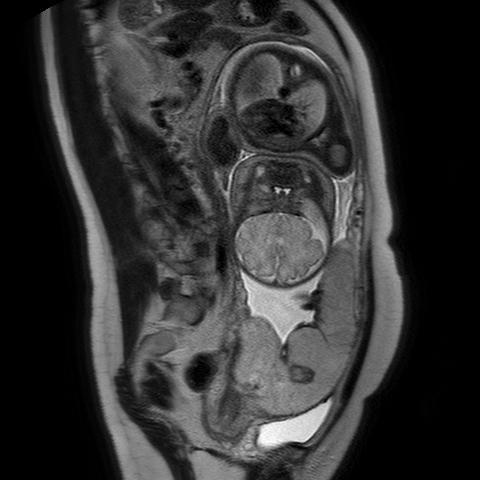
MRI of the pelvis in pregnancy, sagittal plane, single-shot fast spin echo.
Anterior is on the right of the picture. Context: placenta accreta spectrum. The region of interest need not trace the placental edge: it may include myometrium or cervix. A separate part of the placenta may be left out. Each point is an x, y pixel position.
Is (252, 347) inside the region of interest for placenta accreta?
Yes.
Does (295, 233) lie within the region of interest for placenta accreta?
No, it is outside.
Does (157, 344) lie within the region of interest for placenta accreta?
No.